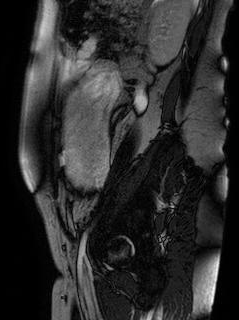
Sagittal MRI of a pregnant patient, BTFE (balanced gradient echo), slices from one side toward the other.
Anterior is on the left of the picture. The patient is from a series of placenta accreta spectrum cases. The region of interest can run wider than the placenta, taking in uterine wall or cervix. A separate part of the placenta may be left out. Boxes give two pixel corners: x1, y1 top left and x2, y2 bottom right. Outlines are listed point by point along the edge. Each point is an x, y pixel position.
Image 1: placenta accreta region of interest, box x1=62 y1=72 x2=119 y2=188.
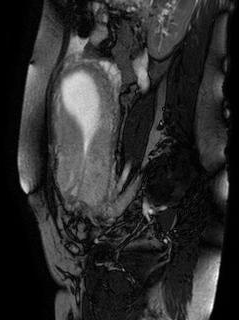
Image 2: region of interest, box x1=50 y1=88 x2=116 y2=216.
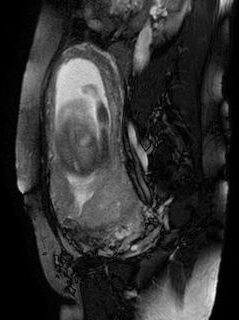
Image 3: region of interest, outline 111,148 145,205 144,234 120,249 107,239 88,242 65,234 54,218 48,189 48,157 65,175 79,216 93,193 95,177 111,164.
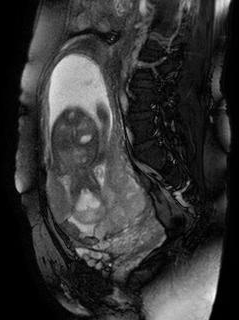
Image 4: region of interest, outline 118,114 129,161 155,207 160,228 159,234 143,252 113,256 107,251 73,246 61,231 46,203 47,171 44,159 62,184 65,198 71,207 70,215 65,218 78,229 79,237 90,236 94,233 94,226 109,209 102,190 109,139 114,117.
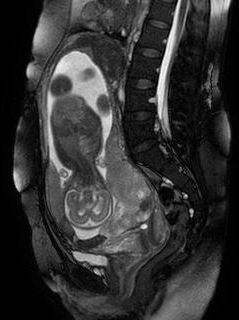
Image 5: region of interest, outline 113,92 123,118 128,154 152,182 166,224 166,237 150,252 93,254 72,250 62,239 47,205 45,172 51,163 60,183 63,216 77,238 84,241 98,235 112,215 117,198 107,183 105,148 113,123.
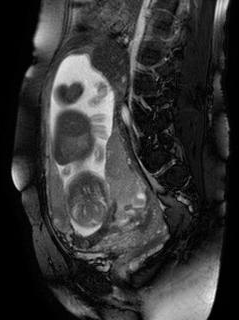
Image 6: region of interest, outline 121,125 127,129 135,158 156,198 167,240 122,253 71,250 60,241 49,219 45,154 51,158 61,181 63,204 70,226 79,236 88,237 99,230 113,205 105,176 105,159 108,141.
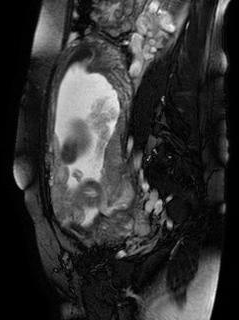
Image 7: region of interest, outline 125,106 126,171 135,192 134,201 141,205 148,216 146,225 142,235 133,235 111,243 106,240 82,245 79,238 65,231 55,220 47,186 46,151 54,136 59,161 67,170 64,183 74,191 82,204 79,208 82,215 77,224 82,229 86,228 101,213 102,170 106,148 112,140.
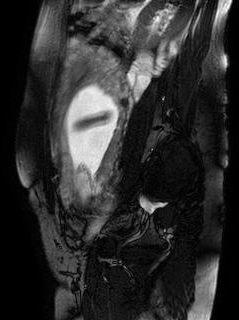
Image 8: region of interest, outline 59,125 67,142 73,172 76,173 80,167 84,167 93,182 98,172 110,167 110,175 102,191 79,206 73,205 70,200 68,207 63,204 53,152 53,143.